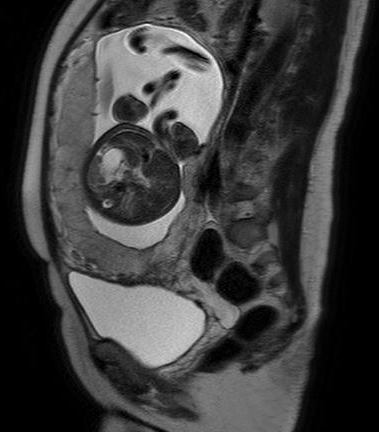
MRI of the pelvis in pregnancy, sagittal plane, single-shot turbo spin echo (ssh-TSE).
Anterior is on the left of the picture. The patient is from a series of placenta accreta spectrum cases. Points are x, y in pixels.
{"amniotic fluid": "(125, 74)", "paraspinal muscle": "(305, 100)", "placenta": "(74, 102) and (161, 271)", "iliopsoas muscle": "(241, 124)", "rectum or sigmoid colon": "(238, 285)", "maternal bladder": "(169, 327)", "subcutaneous fat": "(274, 391)"}